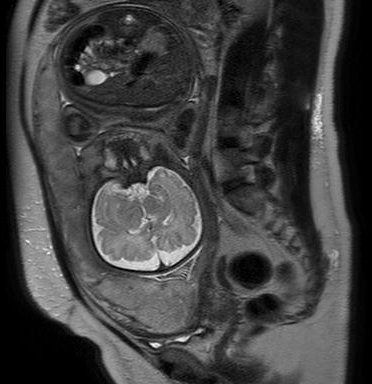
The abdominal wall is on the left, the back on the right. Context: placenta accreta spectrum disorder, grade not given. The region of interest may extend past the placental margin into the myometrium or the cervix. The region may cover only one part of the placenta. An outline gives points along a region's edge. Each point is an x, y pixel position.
Sagittal MRI of the gravid uterus, single-shot fast spin echo.
Region of interest for placenta accreta: outline 48,49 57,92 57,129 72,150 80,220 86,245 98,263 122,273 178,282 191,274 205,243 213,235 215,245 197,322 181,333 151,336 131,331 93,301 72,273 62,247 34,128 36,74.
- From top to bottom the region covers roughly 75% of the picture.
- It fills about 8% of the picture.